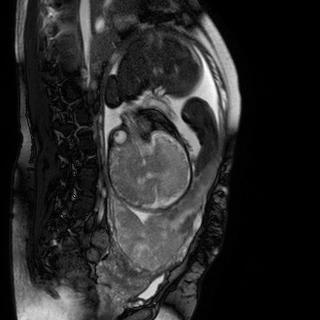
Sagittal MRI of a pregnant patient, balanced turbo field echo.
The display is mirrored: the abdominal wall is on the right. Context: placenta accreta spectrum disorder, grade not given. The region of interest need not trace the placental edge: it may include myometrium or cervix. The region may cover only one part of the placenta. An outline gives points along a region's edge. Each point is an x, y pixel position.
- The region of interest for placenta accreta fills about 7% of the picture.
Region of interest for placenta accreta: outline 222,156 209,164 177,206 143,225 109,188 106,219 110,248 98,268 100,278 114,292 121,297 136,295 184,257 200,224 205,198.